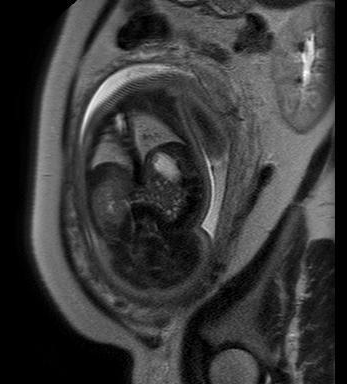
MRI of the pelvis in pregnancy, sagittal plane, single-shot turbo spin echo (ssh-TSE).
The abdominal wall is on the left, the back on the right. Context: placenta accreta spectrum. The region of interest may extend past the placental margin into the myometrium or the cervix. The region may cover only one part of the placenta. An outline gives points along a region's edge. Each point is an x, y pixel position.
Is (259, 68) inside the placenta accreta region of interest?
No, it lies outside the region.
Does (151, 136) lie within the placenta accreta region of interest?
No, it lies outside the region.
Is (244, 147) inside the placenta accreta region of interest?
Yes.
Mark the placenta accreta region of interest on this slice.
Placenta accreta region of interest: outline 166,51 196,51 222,65 247,86 261,147 231,256 219,279 199,295 210,268 227,190 232,127 217,109 208,85 198,72 148,57.